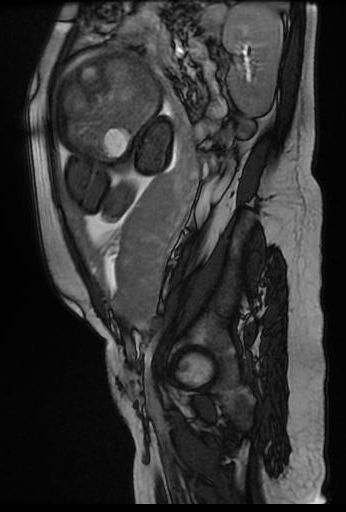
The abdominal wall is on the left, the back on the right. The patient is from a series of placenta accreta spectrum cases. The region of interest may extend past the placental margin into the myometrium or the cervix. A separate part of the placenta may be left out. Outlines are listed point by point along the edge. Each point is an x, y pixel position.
MRI of the pelvis in pregnancy, sagittal plane.
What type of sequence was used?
Balanced turbo field echo.
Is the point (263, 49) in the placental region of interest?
No.
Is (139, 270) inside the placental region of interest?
Yes, it is inside.
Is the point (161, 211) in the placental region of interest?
Yes, it is inside.
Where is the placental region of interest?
Placental region of interest: outline (181, 169) (197, 171) (195, 193) (144, 331) (118, 316) (112, 306) (119, 289) (115, 264) (124, 221) (159, 175).